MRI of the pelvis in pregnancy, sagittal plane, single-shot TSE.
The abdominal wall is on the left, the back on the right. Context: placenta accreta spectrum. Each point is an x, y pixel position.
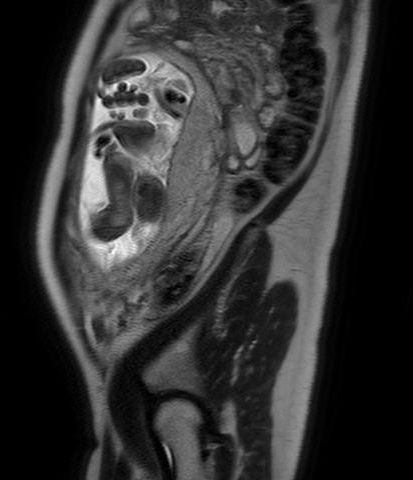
Position of the maternal bowel: (303, 63) and (281, 155).
Position of the placenta: (207, 119).
Position of the amniotic fluid: (93, 196) and (107, 254).
Position of the subcutaneous fat: (298, 235).
Position of the gluteal muscle: (247, 392).